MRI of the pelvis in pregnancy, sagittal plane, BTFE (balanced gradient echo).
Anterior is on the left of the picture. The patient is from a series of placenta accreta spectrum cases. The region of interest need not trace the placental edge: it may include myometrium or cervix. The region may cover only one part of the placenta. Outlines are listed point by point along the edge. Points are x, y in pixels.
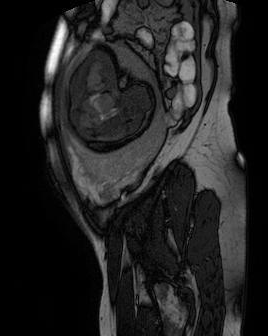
{"placenta accreta region of interest": "outline 158,92 166,137 137,188 125,188 107,205 92,204 76,188 66,162 61,121 89,152 119,150 151,129"}
The region takes up about 5% of the picture's area.